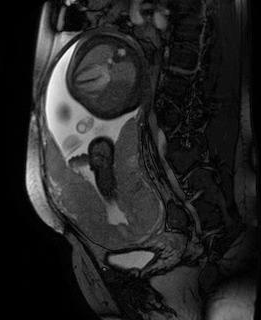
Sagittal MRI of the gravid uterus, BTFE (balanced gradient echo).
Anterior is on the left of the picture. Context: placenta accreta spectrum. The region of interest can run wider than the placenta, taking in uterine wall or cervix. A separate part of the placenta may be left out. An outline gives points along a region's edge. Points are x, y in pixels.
Measurements: The region of interest for placenta accreta fills about 10% of the picture. From top to bottom the region covers roughly 40% of the picture.
Region of interest for placenta accreta: outline (140, 116) (143, 154) (148, 174) (162, 202) (165, 231) (185, 232) (186, 243) (181, 252) (156, 248) (106, 248) (83, 235) (50, 198) (45, 172) (45, 133) (52, 139) (64, 168) (84, 179) (92, 188) (106, 210) (105, 220) (114, 226) (129, 227) (129, 220) (118, 203) (115, 152) (123, 126).